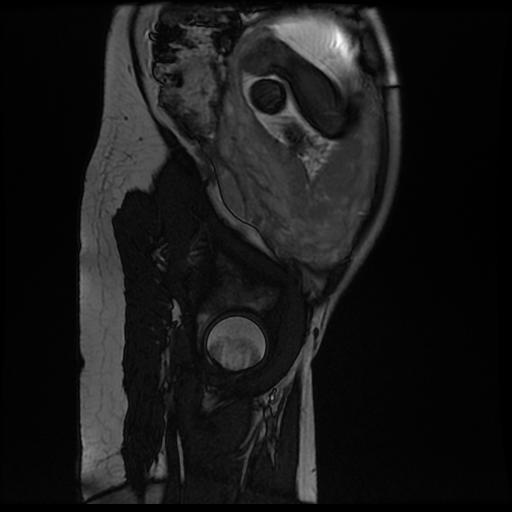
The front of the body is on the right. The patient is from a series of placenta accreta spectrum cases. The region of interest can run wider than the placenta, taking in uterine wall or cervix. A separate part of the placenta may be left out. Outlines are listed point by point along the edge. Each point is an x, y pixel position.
Sagittal MRI of a pregnant patient, BTFE (balanced gradient echo).
Placenta accreta region of interest: outline 231,65 218,144 263,242 277,259 292,257 315,273 340,263 373,212 387,147 379,107 370,104 310,190 294,154 251,114 240,71.
- The region fills about 7% of the picture.
- It spans about 40% of the picture's height.